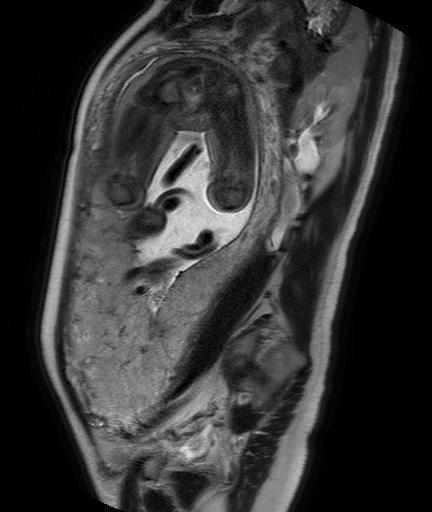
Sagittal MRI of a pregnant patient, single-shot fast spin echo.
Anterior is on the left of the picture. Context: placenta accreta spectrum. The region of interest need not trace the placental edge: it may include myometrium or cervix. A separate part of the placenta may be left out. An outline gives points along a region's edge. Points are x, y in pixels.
Position of the region of interest for placenta accreta: outline (100, 170) (131, 250) (126, 280) (148, 316) (160, 313) (186, 268) (234, 243) (245, 229) (228, 280) (190, 332) (150, 415) (127, 434) (100, 426) (85, 412) (67, 372) (81, 200).
- The region spans about 50% of the picture's height.